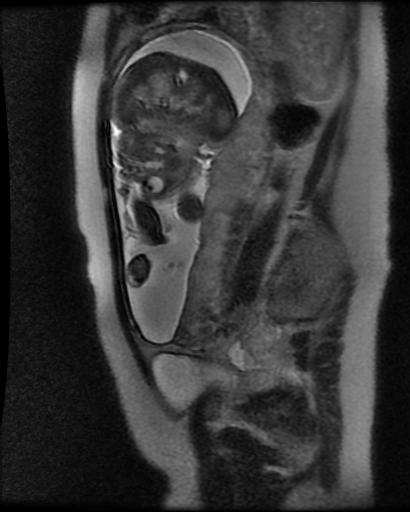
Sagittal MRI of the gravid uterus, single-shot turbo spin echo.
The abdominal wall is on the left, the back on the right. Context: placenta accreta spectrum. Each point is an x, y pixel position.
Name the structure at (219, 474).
Hip or thigh muscle.
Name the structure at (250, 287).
Iliopsoas muscle.
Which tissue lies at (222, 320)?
Placenta.
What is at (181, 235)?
Amniotic fluid.
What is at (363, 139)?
Subcutaneous fat.